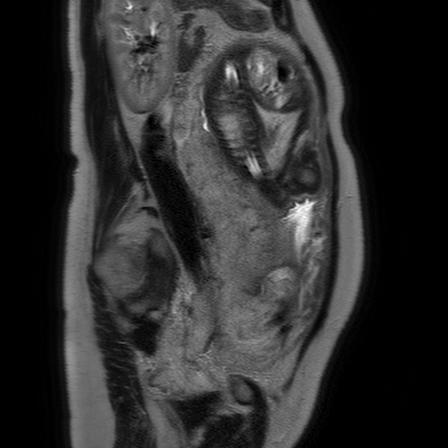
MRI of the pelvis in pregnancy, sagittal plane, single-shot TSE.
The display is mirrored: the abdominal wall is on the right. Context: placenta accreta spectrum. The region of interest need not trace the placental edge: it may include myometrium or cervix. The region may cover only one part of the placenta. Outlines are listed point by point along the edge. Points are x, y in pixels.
{"placental region of interest": "outline 189,84 175,114 180,174 204,222 211,288 228,350 261,364 276,357 281,344 278,334 253,320 249,308 251,293 268,267 273,235 201,134 198,101"}
At its thickest the region measures about 25% of its long extent.